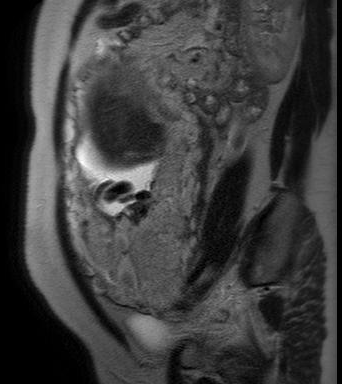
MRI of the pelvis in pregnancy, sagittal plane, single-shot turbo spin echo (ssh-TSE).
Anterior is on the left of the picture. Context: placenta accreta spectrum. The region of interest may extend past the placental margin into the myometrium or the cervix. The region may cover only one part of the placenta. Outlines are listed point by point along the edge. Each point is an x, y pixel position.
From top to bottom the placenta accreta region of interest covers roughly 70% of the picture.
{"placenta accreta region of interest": "outline 145,53 202,117 209,136 191,252 181,286 170,305 158,313 136,310 96,290 67,238 64,199 67,137 81,186 95,209 102,215 121,214 132,223 145,217 171,144 144,76"}